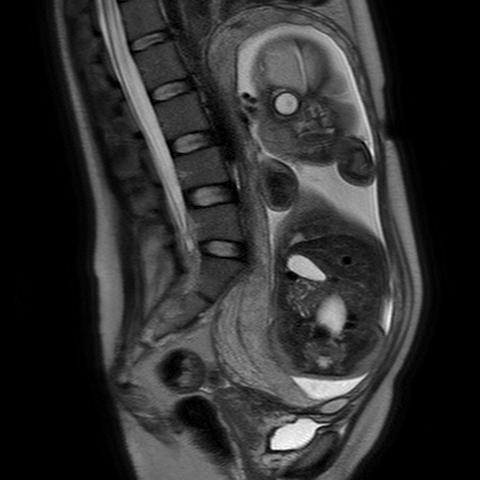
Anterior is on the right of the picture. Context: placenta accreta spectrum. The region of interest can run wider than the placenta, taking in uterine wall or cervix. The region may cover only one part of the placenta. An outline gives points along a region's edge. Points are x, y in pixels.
MRI of the pelvis in pregnancy, sagittal plane, single-shot turbo spin echo (ssh-TSE).
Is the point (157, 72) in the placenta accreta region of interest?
No, it is outside.
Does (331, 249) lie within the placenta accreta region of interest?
No, it is outside.
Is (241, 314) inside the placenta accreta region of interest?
Yes, it is inside.
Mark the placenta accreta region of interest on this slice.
Placenta accreta region of interest: outline 260,3 235,11 217,29 206,52 236,138 248,222 245,263 220,301 215,324 216,348 224,369 249,391 216,392 231,427 237,431 267,416 301,410 316,401 281,373 265,337 270,249 257,193 253,150 235,100 237,48 247,33 259,28 301,22 316,26 351,49 346,33 326,15 298,4.